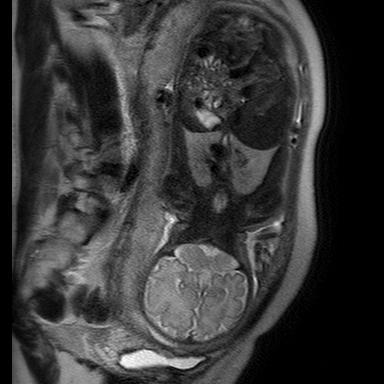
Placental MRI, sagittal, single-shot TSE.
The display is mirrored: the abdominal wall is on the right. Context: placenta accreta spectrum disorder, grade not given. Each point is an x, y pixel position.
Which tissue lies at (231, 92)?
Fetal trunk.
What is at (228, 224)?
Fetal face or neck.
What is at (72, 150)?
Maternal bowel.
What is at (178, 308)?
Fetal brain.
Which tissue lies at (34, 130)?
Paraspinal muscle.